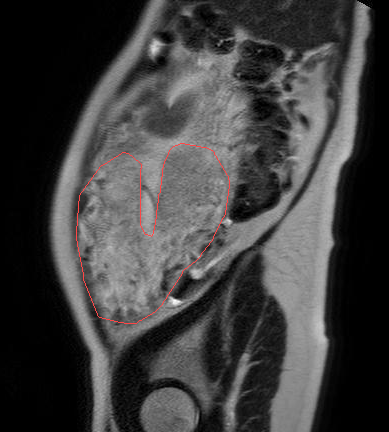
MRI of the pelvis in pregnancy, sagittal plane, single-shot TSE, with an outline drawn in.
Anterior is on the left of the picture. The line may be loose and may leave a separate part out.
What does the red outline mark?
The placental region of interest. At its thickest the region measures about 40% of its long extent. It spans about 40% of the picture's height.